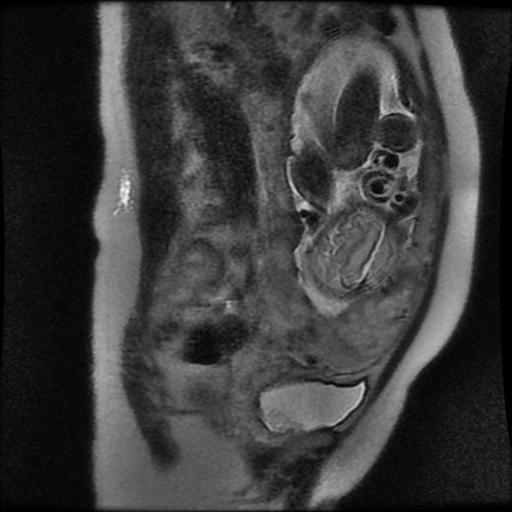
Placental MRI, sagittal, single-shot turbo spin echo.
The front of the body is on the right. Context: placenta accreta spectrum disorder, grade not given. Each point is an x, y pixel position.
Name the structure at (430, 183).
Myometrium.
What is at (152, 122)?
Paraspinal muscle.
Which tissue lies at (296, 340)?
Placenta.
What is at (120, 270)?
Subcutaneous fat.
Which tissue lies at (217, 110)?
Iliopsoas muscle.